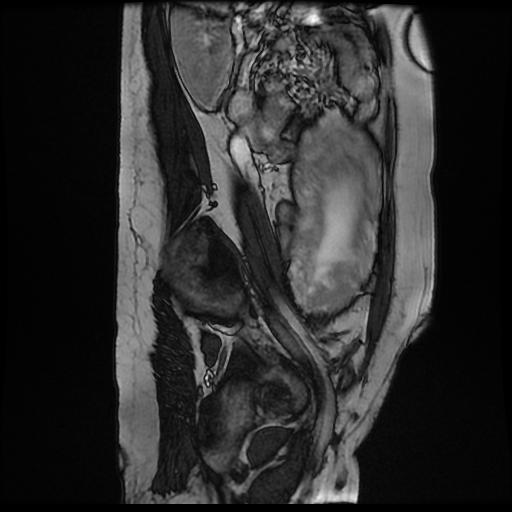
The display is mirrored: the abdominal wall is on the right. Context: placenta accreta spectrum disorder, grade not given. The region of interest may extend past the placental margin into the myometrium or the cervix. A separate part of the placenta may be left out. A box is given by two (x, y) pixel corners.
MRI of the pelvis in pregnancy, sagittal plane, balanced SSFP.
Position of the region of interest for placenta accreta: box (290, 262)-(363, 315).
- The region fills about 1% of the picture.